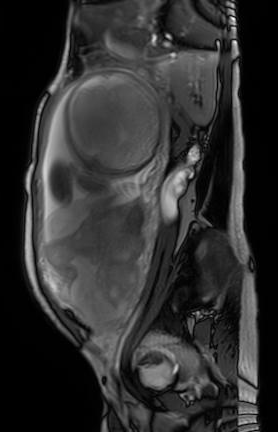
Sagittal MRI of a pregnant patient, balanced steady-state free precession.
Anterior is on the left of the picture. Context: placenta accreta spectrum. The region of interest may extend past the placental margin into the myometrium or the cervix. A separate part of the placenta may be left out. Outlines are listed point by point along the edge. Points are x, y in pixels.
The placental region of interest spans about 40% of the picture's height.
Placental region of interest: outline 151,179 157,213 147,278 117,343 102,352 81,320 47,287 43,225 62,207.